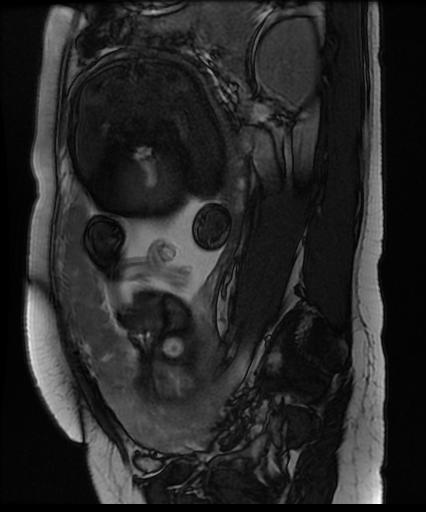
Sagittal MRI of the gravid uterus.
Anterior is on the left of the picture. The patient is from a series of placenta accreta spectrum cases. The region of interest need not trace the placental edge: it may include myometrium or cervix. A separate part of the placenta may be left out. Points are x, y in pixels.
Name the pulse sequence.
BTFE (balanced gradient echo).
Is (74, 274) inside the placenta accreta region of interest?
Yes, it is inside.
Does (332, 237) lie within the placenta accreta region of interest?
No.
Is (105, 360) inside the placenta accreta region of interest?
Yes.